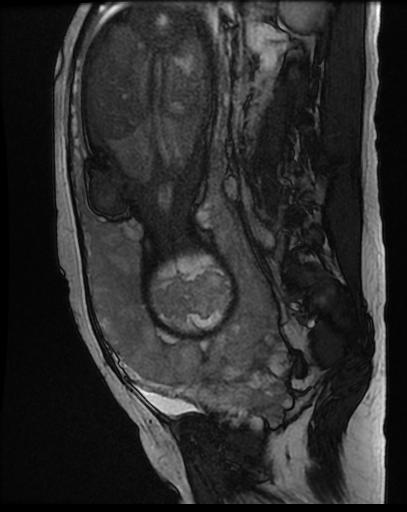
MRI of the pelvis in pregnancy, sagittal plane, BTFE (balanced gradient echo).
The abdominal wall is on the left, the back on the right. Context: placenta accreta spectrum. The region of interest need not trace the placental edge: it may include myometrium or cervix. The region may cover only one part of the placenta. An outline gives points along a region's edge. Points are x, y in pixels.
Position of the placental region of interest: outline 215,146 222,189 245,221 265,269 272,310 285,344 289,405 278,421 269,425 138,387 125,376 101,335 88,279 78,206 94,218 123,227 135,238 137,290 151,319 154,339 171,345 194,342 206,353 213,348 239,313 236,277 213,237.
Measurements: The region spans about 55% of the picture's height. It takes up about 11% of the picture's area.